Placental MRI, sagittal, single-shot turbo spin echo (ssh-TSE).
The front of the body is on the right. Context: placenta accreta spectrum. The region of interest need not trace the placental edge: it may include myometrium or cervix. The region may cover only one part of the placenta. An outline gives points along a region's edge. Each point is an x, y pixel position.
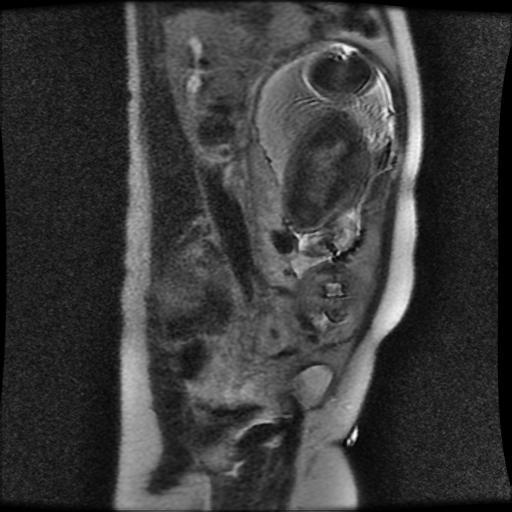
Placenta accreta region of interest: outline (244, 115) (236, 145) (260, 261) (258, 300) (246, 318) (248, 348) (259, 357) (283, 355) (306, 348) (287, 311) (296, 281) (275, 249) (270, 228) (281, 220) (276, 186).
From top to bottom the region covers roughly 45% of the picture. At its thickest the region measures about 20% of its long extent.